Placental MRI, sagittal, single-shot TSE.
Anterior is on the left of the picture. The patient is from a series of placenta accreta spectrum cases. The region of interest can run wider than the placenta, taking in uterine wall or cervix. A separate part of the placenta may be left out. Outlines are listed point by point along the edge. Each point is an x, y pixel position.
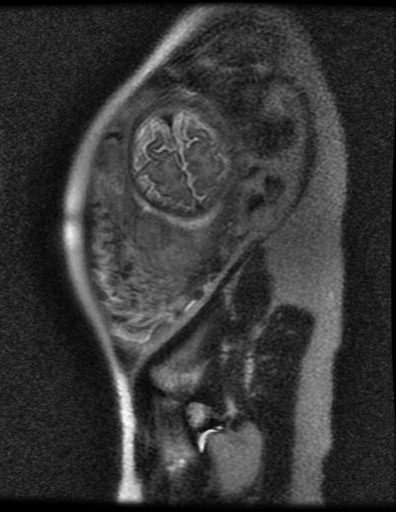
Position of the placenta accreta region of interest: outline 125,124 126,188 143,213 189,228 215,219 214,270 203,291 143,334 110,314 97,290 89,238 89,197 102,147.
Measurements: The region spans about 40% of the picture's height. At its thickest the region measures about 50% of its long extent.